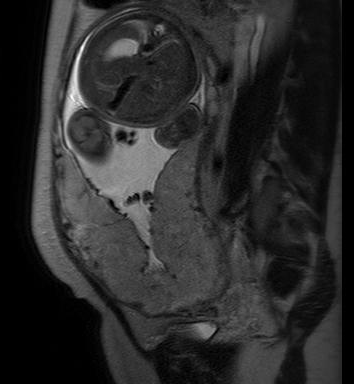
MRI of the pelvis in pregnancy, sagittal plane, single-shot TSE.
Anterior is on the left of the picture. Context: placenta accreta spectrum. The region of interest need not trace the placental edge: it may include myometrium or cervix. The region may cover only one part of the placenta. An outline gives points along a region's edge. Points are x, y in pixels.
The placental region of interest fills about 13% of the picture.
Placental region of interest: outline 199,139 201,205 229,264 227,286 206,309 144,315 96,282 74,258 60,223 57,157 63,149 69,152 96,197 106,199 130,221 146,249 142,269 154,275 166,271 152,244 156,187 168,159.